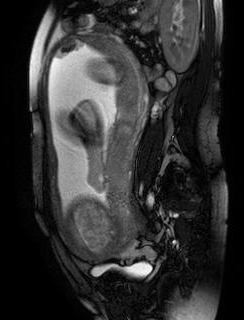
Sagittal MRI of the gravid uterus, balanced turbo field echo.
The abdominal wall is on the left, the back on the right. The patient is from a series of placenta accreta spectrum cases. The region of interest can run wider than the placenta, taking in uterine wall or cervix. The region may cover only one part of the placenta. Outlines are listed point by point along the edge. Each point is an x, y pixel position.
At its thickest the placenta accreta region of interest measures about 15% of its long extent.
Placenta accreta region of interest: outline 89,28 121,37 142,65 148,87 148,112 133,164 135,200 145,216 144,233 134,239 132,251 117,259 107,259 120,238 121,220 107,192 106,163 119,107 118,92 128,67 87,42 83,32.